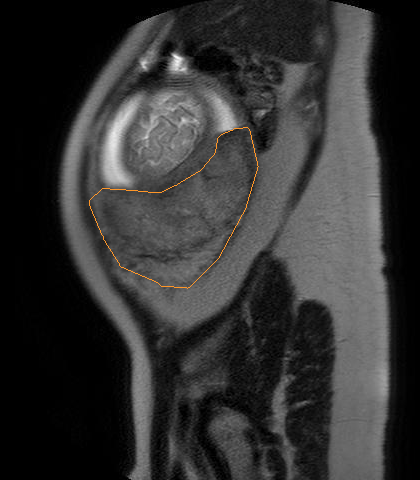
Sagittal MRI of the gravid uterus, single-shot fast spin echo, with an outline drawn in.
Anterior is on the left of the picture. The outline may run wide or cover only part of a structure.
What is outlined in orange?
The placenta accreta region of interest. It is at most about 50% as thick as it is long.